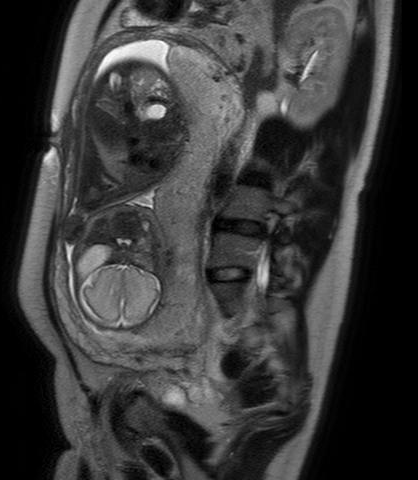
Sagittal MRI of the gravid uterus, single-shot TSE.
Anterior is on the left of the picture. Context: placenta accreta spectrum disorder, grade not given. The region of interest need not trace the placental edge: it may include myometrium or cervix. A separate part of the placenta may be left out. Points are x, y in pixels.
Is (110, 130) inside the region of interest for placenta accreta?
No.
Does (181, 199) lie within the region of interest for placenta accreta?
Yes.
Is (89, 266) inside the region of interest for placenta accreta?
No, it lies outside the region.